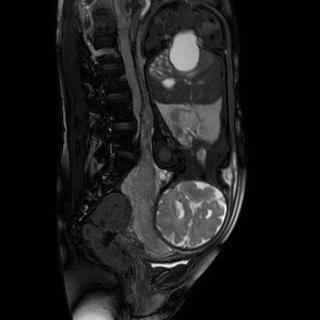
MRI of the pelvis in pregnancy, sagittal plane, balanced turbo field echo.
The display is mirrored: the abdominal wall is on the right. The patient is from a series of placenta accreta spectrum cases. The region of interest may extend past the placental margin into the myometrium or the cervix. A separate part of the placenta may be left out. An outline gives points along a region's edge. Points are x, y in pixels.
{"region of interest for placenta accreta": "outline 148,105 144,105 140,120 141,154 122,187 132,202 130,227 118,233 118,236 122,247 134,254 150,258 173,258 175,251 157,237 151,226 155,172 151,161 151,112"}
The region spans about 50% of the picture's height. It fills about 3% of the picture.